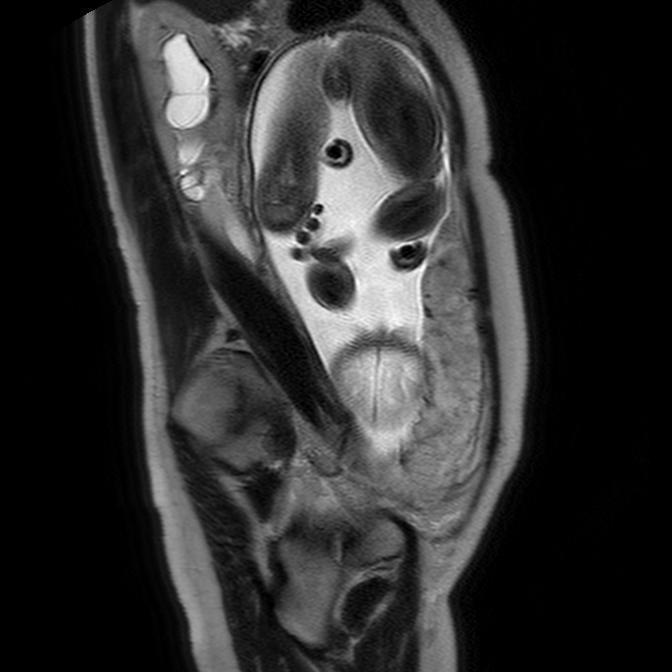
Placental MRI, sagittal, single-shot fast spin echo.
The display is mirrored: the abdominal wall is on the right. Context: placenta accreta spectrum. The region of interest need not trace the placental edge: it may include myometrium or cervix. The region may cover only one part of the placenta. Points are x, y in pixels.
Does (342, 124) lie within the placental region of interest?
No, it lies outside the region.
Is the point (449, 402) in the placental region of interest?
Yes, it is inside.